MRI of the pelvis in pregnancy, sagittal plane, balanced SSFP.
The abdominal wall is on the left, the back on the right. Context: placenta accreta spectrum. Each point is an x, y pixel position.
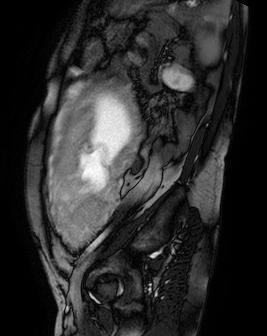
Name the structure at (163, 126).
Maternal bowel.
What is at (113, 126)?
Amniotic fluid.
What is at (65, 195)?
Placenta.
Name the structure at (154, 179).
Iliopsoas muscle.
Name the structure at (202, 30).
Maternal liver.